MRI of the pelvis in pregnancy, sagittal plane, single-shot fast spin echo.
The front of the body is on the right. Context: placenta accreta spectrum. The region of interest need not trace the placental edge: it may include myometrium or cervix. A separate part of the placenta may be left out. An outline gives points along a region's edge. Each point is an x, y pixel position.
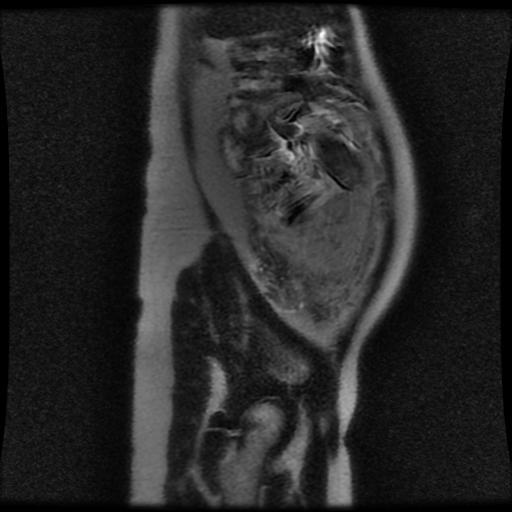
Placental region of interest: outline 368,182 302,222 269,222 249,210 254,244 267,267 314,311 333,306 370,259.
- The region spans about 25% of the picture's height.
- It takes up about 4% of the picture's area.